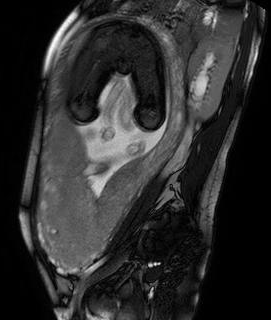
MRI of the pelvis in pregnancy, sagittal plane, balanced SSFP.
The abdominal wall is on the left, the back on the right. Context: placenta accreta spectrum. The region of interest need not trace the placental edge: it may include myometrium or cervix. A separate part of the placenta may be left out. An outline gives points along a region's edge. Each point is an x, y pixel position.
At its thickest the placental region of interest measures about 45% of its long extent.
{"placental region of interest": "outline 58,116 68,118 82,134 84,159 80,171 96,201 116,170 148,154 137,198 109,247 93,266 71,274 60,274 53,265 37,225 44,140"}